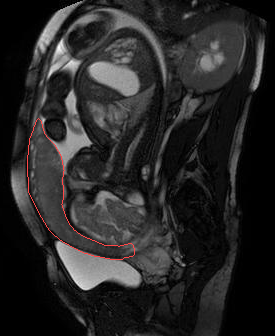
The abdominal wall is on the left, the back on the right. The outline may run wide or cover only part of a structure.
MRI of the pelvis in pregnancy, sagittal plane, balanced turbo field echo, with an outline drawn in.
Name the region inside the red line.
The placenta accreta region of interest. It spans about 40% of the picture's height.